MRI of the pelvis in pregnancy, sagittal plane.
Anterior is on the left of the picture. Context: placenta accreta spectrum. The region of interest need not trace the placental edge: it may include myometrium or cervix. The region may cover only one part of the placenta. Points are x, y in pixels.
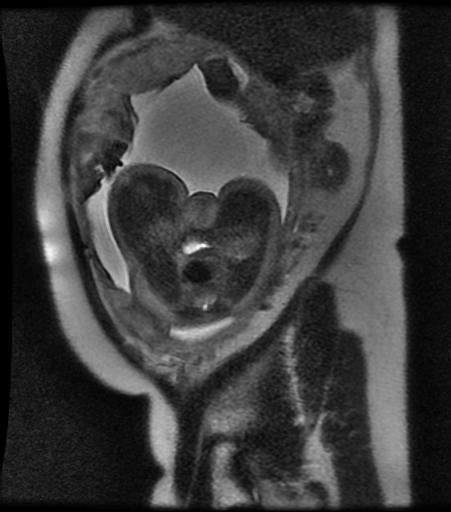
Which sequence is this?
Single-shot turbo spin echo (ssh-TSE).
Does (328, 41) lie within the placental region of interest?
No, it is outside.
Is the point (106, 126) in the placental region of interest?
Yes.